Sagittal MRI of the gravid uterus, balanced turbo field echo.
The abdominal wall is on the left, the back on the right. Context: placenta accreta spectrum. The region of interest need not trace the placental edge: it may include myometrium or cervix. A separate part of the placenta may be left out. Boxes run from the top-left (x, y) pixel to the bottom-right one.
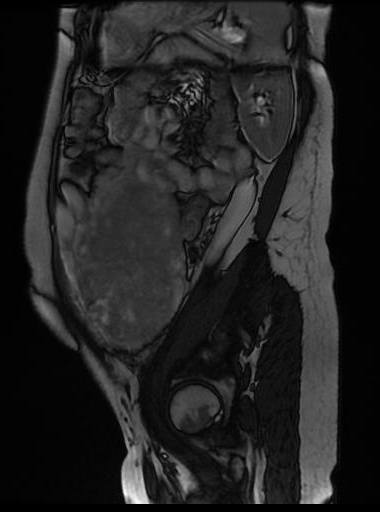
The region of interest for placenta accreta fills about 6% of the picture.
{"region of interest for placenta accreta": "box (80, 179) to (184, 345)"}